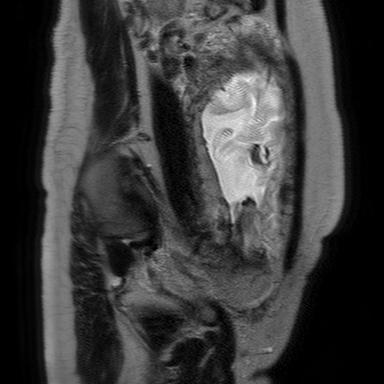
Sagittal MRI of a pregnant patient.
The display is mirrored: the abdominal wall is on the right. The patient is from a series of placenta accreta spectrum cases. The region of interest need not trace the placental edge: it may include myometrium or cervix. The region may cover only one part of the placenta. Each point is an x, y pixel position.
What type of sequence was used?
Single-shot turbo spin echo (ssh-TSE).
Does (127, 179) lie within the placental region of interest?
No.
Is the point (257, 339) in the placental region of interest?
No.
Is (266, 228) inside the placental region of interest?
Yes, it lies within the region.